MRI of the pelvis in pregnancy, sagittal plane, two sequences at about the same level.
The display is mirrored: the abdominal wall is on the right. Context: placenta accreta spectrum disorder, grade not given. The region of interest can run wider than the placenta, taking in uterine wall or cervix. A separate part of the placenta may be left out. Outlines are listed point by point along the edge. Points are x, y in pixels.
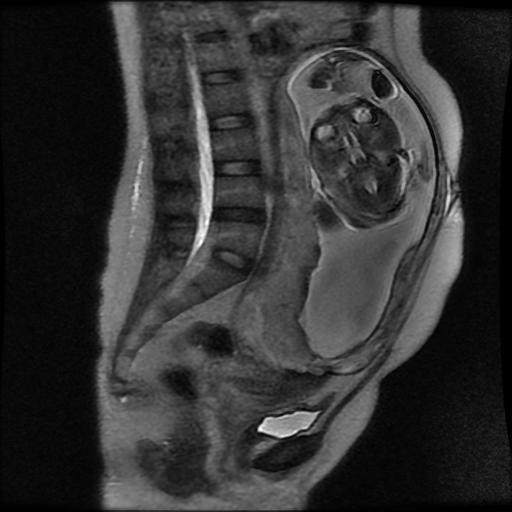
Image 1, single-shot turbo spin echo (ssh-TSE): region of interest for placenta accreta, outline 282,82 273,147 271,220 258,269 234,306 234,332 249,359 211,366 211,382 219,400 243,409 274,409 297,403 312,395 327,372 353,370 377,357 405,294 417,251 417,247 409,249 383,317 359,348 330,358 312,353 297,317 308,273 318,254 318,239 301,135.
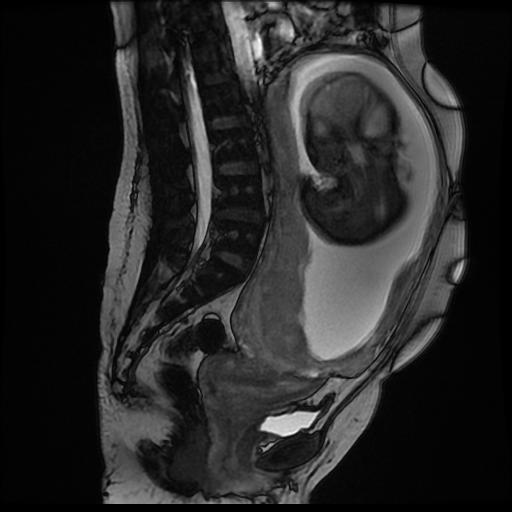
Image 2, BTFE (balanced gradient echo): region of interest, outline 283,72 266,90 275,193 264,252 229,322 241,354 219,358 211,354 198,367 198,383 210,401 229,410 277,408 313,392 331,374 351,376 363,371 390,339 427,253 427,249 420,251 396,278 377,328 360,351 339,360 312,356 300,310 307,232 297,194.